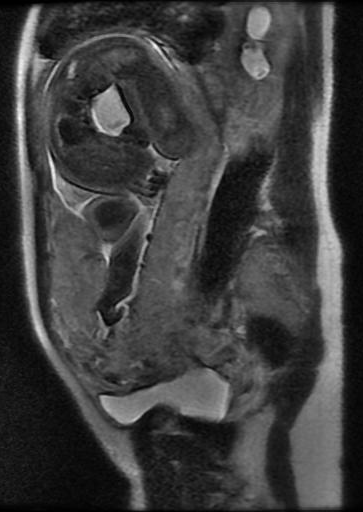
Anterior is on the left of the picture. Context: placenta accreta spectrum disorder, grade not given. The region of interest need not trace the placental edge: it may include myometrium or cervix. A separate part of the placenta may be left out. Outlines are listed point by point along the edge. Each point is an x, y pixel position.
Sagittal MRI of a pregnant patient, single-shot turbo spin echo (ssh-TSE).
- The placenta accreta region of interest fills about 12% of the picture.
Placenta accreta region of interest: outline 187,62 197,75 219,143 193,252 192,272 203,305 200,345 196,356 169,378 111,393 94,383 57,341 47,285 47,194 50,192 58,205 87,229 100,252 94,316 101,337 106,339 133,311 156,219 177,168 194,159 208,140 180,74 180,64.